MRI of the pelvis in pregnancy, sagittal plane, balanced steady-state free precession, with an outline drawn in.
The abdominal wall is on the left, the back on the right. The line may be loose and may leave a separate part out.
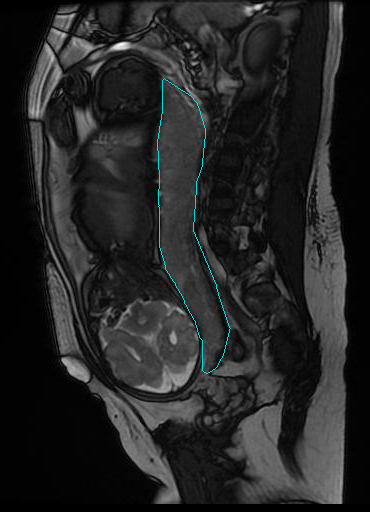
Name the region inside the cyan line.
The region of interest for placenta accreta. It takes up about 5% of the picture's area.